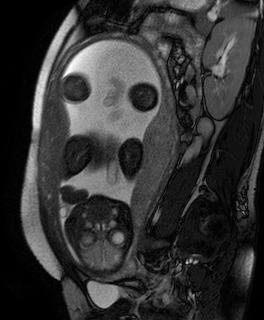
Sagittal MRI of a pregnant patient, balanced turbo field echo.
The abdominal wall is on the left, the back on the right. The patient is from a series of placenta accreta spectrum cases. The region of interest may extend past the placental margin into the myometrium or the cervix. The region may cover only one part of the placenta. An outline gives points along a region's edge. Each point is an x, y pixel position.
- The region of interest for placenta accreta takes up about 5% of the picture's area.
Region of interest for placenta accreta: outline 169,95 174,97 179,146 177,162 138,244 137,259 143,265 143,277 120,277 132,253 136,234 131,200 143,166 144,136 148,125.